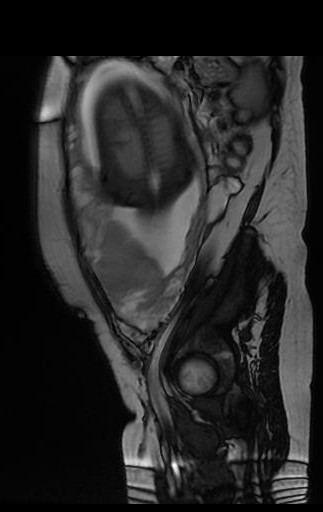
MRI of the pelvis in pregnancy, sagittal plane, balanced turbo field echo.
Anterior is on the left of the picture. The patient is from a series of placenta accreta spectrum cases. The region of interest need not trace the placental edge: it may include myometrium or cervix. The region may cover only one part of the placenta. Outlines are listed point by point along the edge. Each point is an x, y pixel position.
The region of interest for placenta accreta fills about 5% of the picture.
Position of the region of interest for placenta accreta: outline 72,135 106,205 108,222 121,225 145,255 155,260 164,277 182,267 188,236 203,202 200,236 186,279 168,316 149,331 138,331 116,316 83,250 76,228.